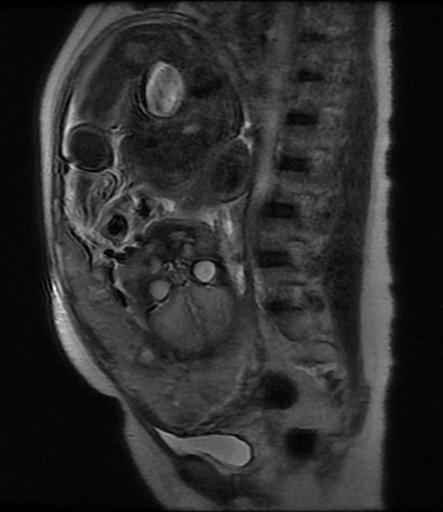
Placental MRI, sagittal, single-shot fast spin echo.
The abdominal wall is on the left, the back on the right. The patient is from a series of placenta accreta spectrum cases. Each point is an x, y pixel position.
Position of the fetal limb: (89, 149).
Position of the fetal trunk: (166, 150).
Position of the subcutaneous fat: (375, 309).
Position of the fetal brain: (214, 321).
Position of the pubic bone: (204, 480).